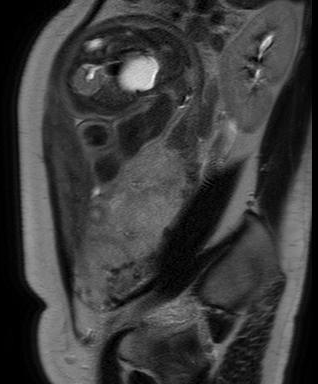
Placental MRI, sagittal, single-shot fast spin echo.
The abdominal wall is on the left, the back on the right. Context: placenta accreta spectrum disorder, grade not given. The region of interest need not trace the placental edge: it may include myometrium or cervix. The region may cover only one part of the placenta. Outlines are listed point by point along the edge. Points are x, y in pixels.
- The placenta accreta region of interest fills about 9% of the picture.
- It spans about 45% of the picture's height.
Placenta accreta region of interest: outline 157,138 190,155 195,174 169,220 149,279 122,302 98,308 79,296 75,272 91,203.